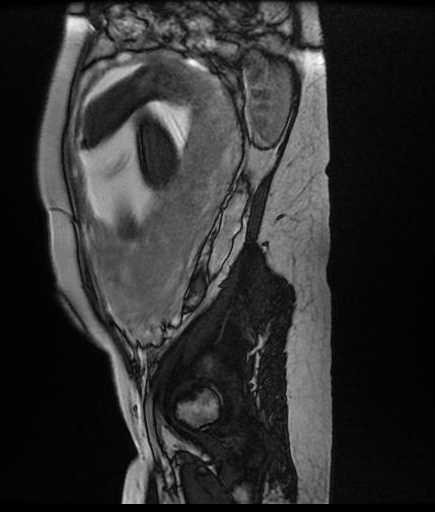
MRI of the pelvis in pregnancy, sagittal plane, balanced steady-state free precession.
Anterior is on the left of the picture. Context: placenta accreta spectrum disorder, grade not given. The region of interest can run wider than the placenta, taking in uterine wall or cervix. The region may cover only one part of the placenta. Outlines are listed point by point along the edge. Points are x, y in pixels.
{"region of interest for placenta accreta": "outline (192, 57) (230, 94) (243, 153) (185, 292) (180, 322) (164, 325) (158, 345) (137, 341) (131, 347) (106, 309) (82, 239) (81, 213) (111, 240) (133, 244) (142, 236) (193, 126) (200, 79)"}
The region spans about 55% of the picture's height.